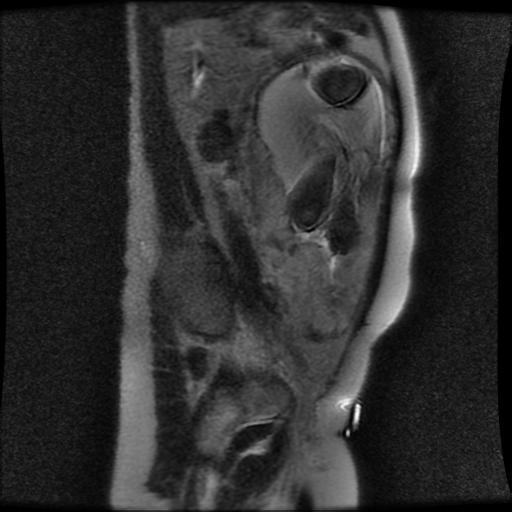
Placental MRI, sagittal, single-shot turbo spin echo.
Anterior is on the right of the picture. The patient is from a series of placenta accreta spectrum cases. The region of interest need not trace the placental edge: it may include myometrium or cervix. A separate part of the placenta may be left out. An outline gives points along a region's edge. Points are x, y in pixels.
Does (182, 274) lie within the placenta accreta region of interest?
No, it is outside.
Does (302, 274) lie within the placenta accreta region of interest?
Yes, it lies within the region.
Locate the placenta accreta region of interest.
Placenta accreta region of interest: outline (248, 127) (233, 157) (267, 295) (301, 333) (315, 336) (345, 330) (373, 259) (381, 182) (377, 161) (360, 205) (362, 237) (339, 259) (332, 279) (321, 246) (295, 243) (285, 192) (270, 163) (269, 151).